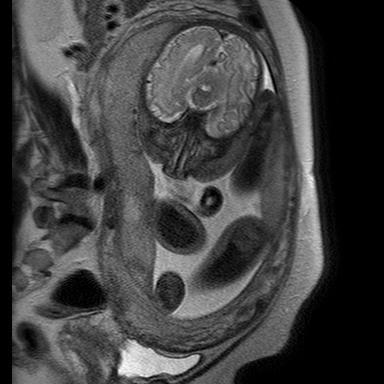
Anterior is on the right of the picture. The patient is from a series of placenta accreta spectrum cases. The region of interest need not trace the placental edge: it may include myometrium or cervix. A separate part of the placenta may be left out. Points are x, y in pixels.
Sagittal MRI of the gravid uterus, single-shot TSE.
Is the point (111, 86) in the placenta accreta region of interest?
Yes, it is inside.
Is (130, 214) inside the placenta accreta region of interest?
Yes, it is inside.
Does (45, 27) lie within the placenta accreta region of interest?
No, it lies outside the region.